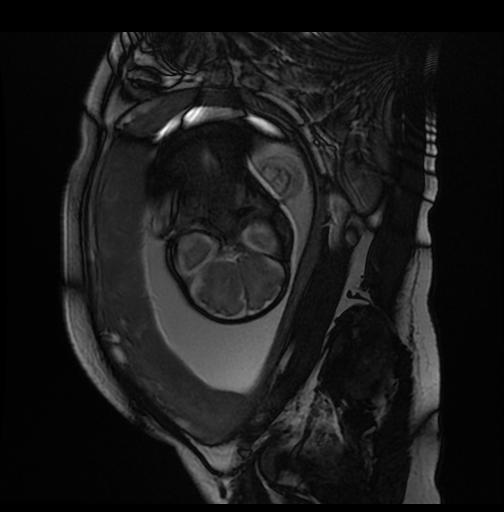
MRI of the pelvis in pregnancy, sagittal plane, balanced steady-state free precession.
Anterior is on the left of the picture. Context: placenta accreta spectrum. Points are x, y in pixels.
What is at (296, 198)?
Amniotic fluid.
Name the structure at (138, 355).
Placenta.
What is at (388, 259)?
Paraspinal muscle.
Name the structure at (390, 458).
Gluteal muscle.
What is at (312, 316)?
Iliopsoas muscle.